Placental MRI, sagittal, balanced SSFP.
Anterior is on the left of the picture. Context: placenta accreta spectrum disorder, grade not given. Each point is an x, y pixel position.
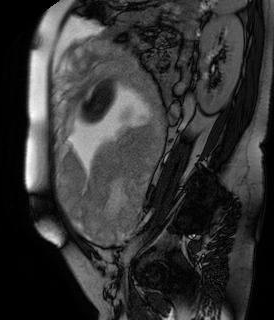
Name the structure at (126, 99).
Amniotic fluid.
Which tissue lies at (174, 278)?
Femoral head.
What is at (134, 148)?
Placenta.
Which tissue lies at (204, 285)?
Gluteal muscle.
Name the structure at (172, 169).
Iliopsoas muscle.